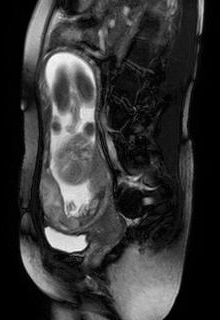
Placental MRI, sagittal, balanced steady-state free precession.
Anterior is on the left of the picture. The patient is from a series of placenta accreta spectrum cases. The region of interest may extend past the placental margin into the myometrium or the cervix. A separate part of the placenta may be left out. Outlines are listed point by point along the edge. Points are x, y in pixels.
The placental region of interest takes up about 6% of the picture's area. It spans about 35% of the picture's height.
Placental region of interest: outline (99, 139) (110, 168) (113, 201) (120, 219) (125, 222) (122, 232) (109, 244) (89, 243) (86, 233) (63, 233) (53, 228) (43, 218) (39, 197) (40, 180) (45, 166) (57, 182) (64, 217) (81, 216) (92, 198) (89, 180) (94, 150).